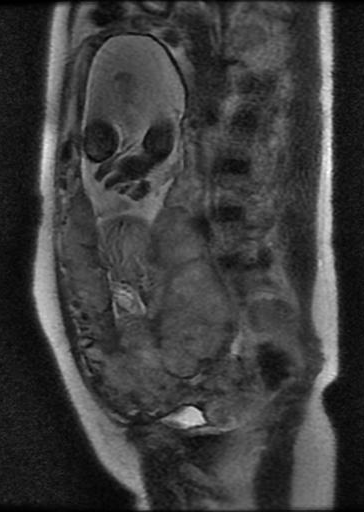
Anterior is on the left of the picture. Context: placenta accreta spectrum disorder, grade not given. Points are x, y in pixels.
Sagittal MRI of the gravid uterus, single-shot turbo spin echo.
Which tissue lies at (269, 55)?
Maternal vertebral body.
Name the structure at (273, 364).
Rectum or sigmoid colon.
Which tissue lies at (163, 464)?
Pubic bone.